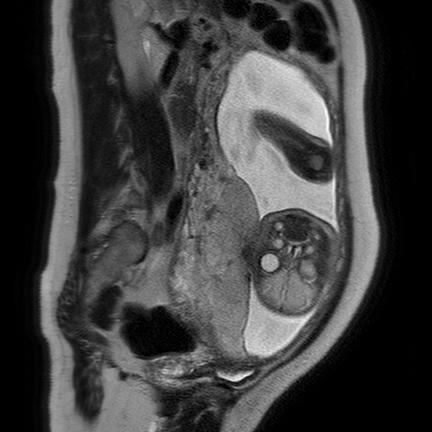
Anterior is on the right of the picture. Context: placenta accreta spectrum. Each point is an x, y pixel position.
Sagittal MRI of the gravid uterus, single-shot fast spin echo.
Maternal bowel: (309, 32).
Paraspinal muscle: (95, 55), (100, 99) and (102, 143).
Maternal kidney: (134, 60).
Amniotic fluid: (283, 89) and (240, 146).
Iliopsoas muscle: (145, 128).
Placenta: (233, 201).